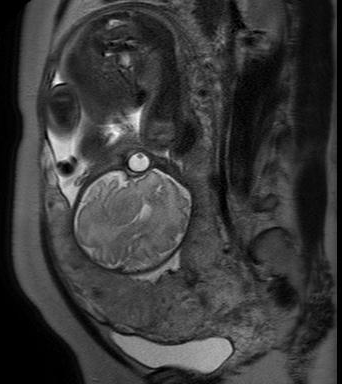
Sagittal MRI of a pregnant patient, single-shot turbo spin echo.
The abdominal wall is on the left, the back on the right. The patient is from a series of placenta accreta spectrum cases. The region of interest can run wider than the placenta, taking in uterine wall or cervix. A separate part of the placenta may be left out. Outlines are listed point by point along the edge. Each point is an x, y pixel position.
Position of the placental region of interest: outline 211,110 213,194 222,223 249,265 254,302 230,327 174,342 158,342 106,324 85,312 71,294 55,256 43,206 44,140 53,184 68,206 66,227 76,251 113,278 154,285 180,268 184,241 198,209 185,162 200,143.
The region takes up about 13% of the picture's area.